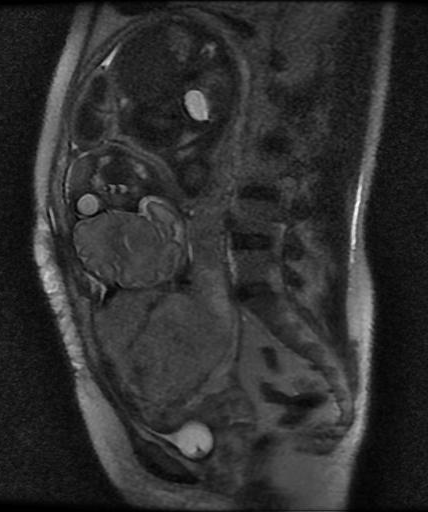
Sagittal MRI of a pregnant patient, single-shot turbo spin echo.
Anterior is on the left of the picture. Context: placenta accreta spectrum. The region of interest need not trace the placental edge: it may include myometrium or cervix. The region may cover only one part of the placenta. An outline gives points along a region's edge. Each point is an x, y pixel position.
Position of the placenta accreta region of interest: outline 210,185 224,202 223,251 237,314 233,386 247,416 236,428 192,420 170,432 146,424 119,397 97,349 91,311 116,289 165,291 191,276 196,206.
Measurements: The region is at most about 50% as thick as it is long. From top to bottom the region covers roughly 50% of the picture.